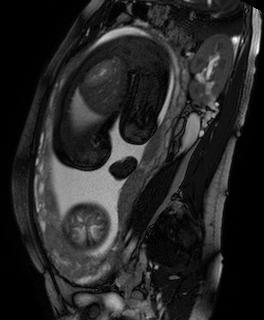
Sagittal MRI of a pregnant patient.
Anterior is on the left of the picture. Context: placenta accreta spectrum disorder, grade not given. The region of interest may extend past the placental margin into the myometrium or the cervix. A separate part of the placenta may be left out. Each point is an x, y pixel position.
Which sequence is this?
Balanced turbo field echo.
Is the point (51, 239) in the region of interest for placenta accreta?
Yes.
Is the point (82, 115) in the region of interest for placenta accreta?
No, it lies outside the region.